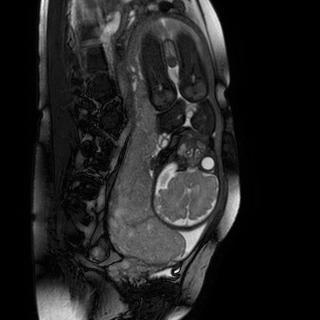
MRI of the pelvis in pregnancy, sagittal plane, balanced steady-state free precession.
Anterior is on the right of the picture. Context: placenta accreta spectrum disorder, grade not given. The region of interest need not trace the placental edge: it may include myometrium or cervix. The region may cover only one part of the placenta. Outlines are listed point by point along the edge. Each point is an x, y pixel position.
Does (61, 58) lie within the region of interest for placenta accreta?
No, it lies outside the region.
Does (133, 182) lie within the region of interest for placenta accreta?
Yes, it is inside.
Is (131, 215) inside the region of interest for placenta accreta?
Yes, it is inside.
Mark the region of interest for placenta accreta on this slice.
Region of interest for placenta accreta: outline 140,80 135,85 132,126 107,200 108,237 120,256 167,268 178,262 184,243 151,214 151,179 142,160 156,142 154,110.